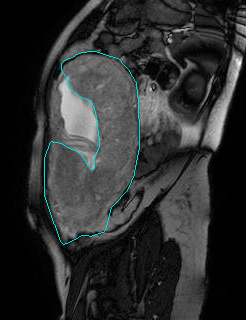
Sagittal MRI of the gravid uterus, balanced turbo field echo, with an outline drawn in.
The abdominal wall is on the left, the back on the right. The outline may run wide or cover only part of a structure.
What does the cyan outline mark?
The region of interest for placenta accreta. It is at most about 30% as thick as it is long.